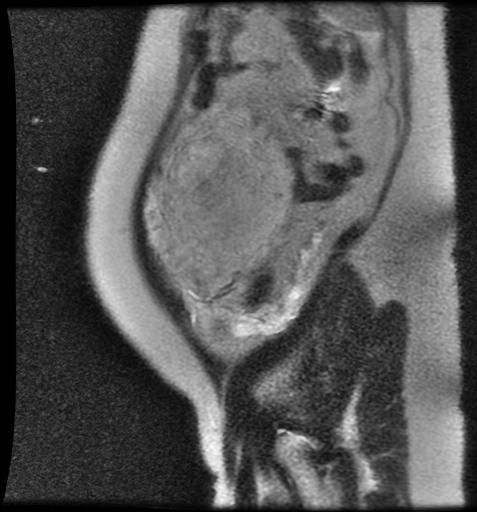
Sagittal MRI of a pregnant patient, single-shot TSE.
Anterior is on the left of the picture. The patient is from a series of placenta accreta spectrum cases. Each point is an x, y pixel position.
Placenta: (215, 195).
Hip bone: (338, 300).
Subcutaneous fat: (434, 307) and (164, 343).
Gluteal muscle: (381, 407).